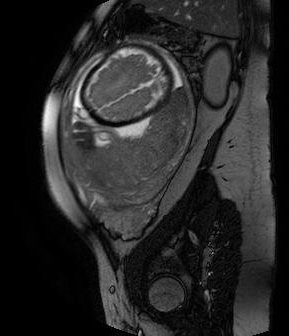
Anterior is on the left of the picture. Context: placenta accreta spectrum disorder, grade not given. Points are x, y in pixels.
Sagittal MRI of the gravid uterus, BTFE (balanced gradient echo).
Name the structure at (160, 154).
Placenta.
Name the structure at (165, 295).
Femoral head.
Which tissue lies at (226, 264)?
Gluteal muscle.
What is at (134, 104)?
Fetal brain.
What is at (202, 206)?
Iliopsoas muscle.